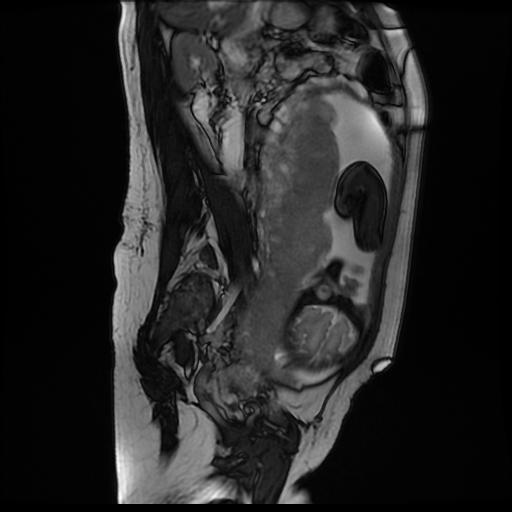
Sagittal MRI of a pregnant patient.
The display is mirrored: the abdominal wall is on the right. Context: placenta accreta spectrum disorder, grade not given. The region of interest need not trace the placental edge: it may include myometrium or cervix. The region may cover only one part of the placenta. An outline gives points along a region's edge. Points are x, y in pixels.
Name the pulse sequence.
Balanced turbo field echo.
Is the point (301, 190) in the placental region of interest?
Yes.
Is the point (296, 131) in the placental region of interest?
Yes, it lies within the region.
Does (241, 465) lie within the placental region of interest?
No.
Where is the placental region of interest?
Placental region of interest: outline 296,90 268,127 256,211 264,257 239,314 243,356 269,380 301,387 276,362 277,346 300,282 328,247 324,211 333,186 333,139 330,106.